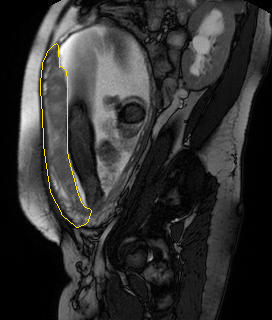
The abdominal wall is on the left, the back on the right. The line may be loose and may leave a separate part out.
Sagittal MRI of the gravid uterus, BTFE (balanced gradient echo), with an outline drawn in.
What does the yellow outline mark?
The region of interest for placenta accreta. From top to bottom the region covers roughly 55% of the picture. It is at most about 15% as thick as it is long.